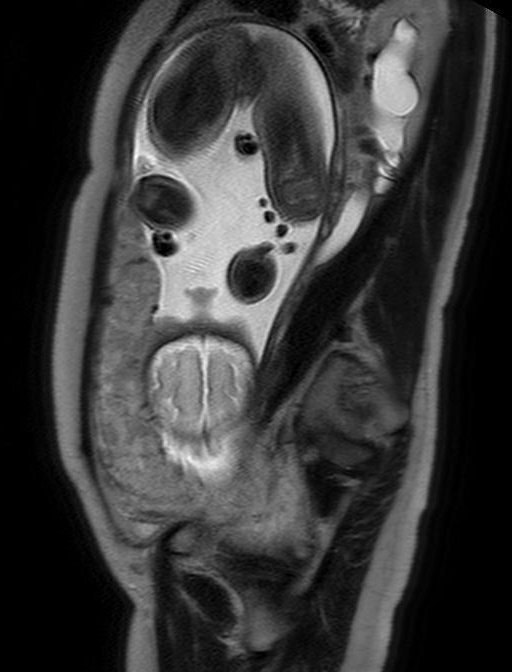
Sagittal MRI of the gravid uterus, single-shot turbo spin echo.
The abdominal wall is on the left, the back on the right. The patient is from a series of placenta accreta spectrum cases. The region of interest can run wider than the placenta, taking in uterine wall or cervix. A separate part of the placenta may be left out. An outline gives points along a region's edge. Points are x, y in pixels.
Measurements: The placenta accreta region of interest spans about 50% of the picture's height.
Position of the placenta accreta region of interest: outline 125,188 132,221 161,282 145,351 151,436 172,465 214,484 235,508 228,520 157,523 130,516 105,480 93,432 90,366 113,219.